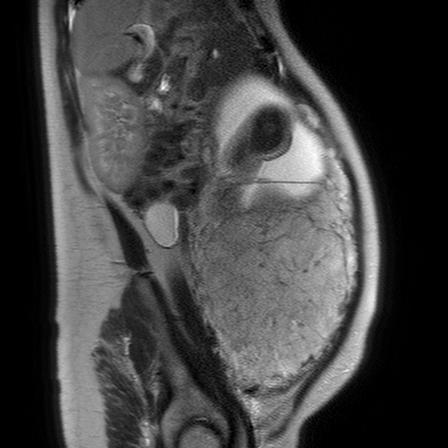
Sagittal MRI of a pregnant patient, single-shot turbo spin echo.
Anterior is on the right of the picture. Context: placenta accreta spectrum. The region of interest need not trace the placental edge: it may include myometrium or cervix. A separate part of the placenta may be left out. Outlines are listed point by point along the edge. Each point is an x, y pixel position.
- The placental region of interest takes up about 12% of the picture's area.
Position of the placental region of interest: outline 309,204 233,215 193,244 199,307 222,370 241,395 277,393 300,378 325,356 348,310 356,260 346,230.